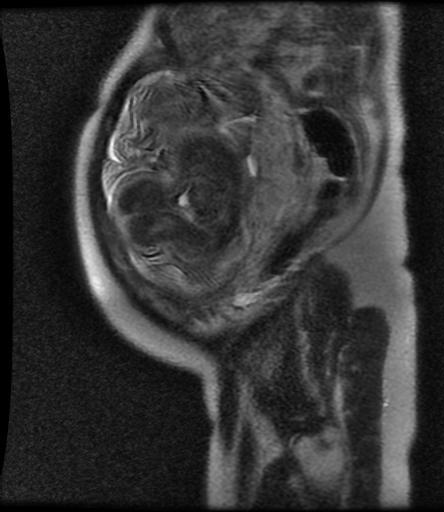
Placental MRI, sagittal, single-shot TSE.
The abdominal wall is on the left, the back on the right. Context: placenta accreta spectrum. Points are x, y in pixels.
Paraspinal muscle: (366, 79).
Subcutaneous fat: (366, 257).
Gluteal muscle: (363, 330) and (361, 426).